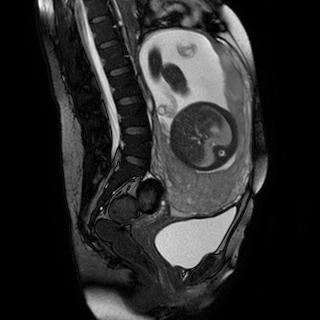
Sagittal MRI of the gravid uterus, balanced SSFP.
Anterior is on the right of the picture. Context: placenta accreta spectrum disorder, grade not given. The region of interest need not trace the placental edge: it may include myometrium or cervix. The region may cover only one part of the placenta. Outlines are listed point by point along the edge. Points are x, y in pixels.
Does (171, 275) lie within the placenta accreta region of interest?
No, it lies outside the region.
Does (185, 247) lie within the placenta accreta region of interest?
No, it lies outside the region.
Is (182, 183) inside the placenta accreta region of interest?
Yes, it is inside.
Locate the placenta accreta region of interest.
Placenta accreta region of interest: outline (217, 40) (214, 48) (223, 61) (225, 92) (238, 123) (239, 152) (231, 166) (203, 174) (174, 157) (156, 122) (151, 166) (153, 175) (165, 187) (163, 199) (151, 213) (135, 220) (135, 234) (153, 238) (174, 220) (213, 216) (238, 199) (248, 180) (250, 86) (234, 53).